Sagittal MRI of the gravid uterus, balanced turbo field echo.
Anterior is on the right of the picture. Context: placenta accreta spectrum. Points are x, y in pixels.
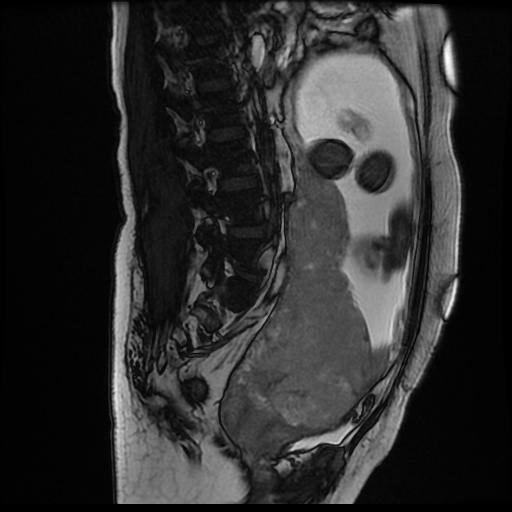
Amniotic fluid: (336, 84), (373, 211) and (382, 304).
Maternal vertebral body: (219, 107).
Placenta: (248, 427).